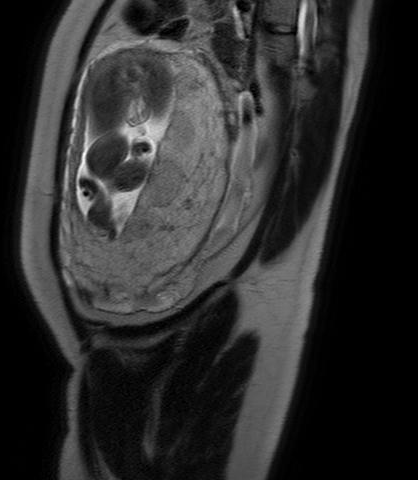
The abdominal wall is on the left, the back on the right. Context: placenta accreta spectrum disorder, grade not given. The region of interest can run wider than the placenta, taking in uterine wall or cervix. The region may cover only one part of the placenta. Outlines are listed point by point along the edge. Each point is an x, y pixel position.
Sagittal MRI of a pregnant patient, single-shot TSE.
Position of the placental region of interest: outline (189, 52) (204, 57) (223, 107) (229, 137) (224, 195) (207, 237) (182, 271) (154, 294) (107, 300) (75, 283) (73, 269) (94, 251) (114, 245) (136, 207) (175, 117) (175, 54).
- The region spans about 50% of the picture's height.
- It takes up about 9% of the picture's area.